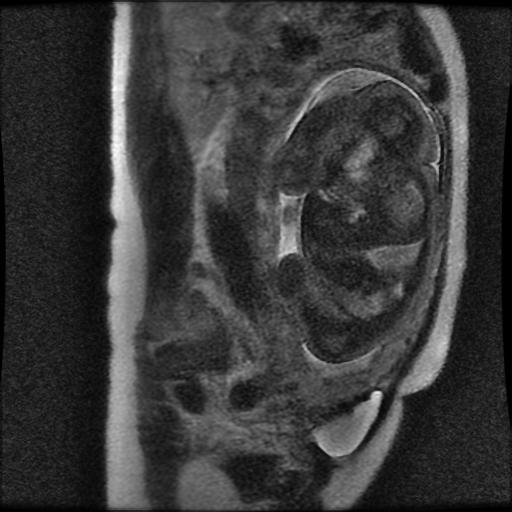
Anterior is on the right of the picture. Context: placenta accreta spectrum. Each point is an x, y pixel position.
MRI of the pelvis in pregnancy, sagittal plane, single-shot turbo spin echo (ssh-TSE).
{"paraspinal muscle": "(149, 41) and (167, 200)", "fetal trunk": "(375, 230)", "iliopsoas muscle": "(228, 234)"}